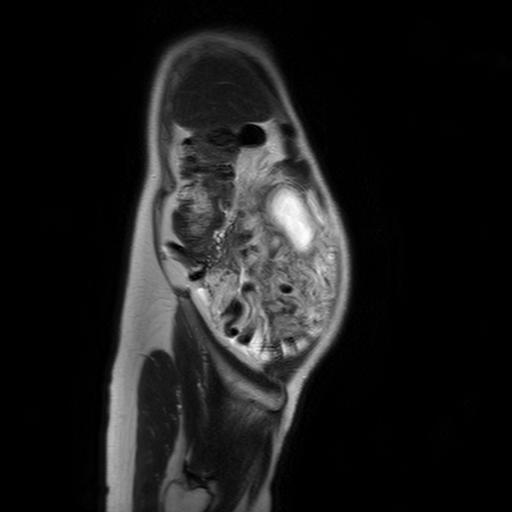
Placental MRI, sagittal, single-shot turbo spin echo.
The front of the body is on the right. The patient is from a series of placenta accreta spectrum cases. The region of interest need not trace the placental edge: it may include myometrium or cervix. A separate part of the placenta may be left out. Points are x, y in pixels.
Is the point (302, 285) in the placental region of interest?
Yes.
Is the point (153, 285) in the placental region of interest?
No, it lies outside the region.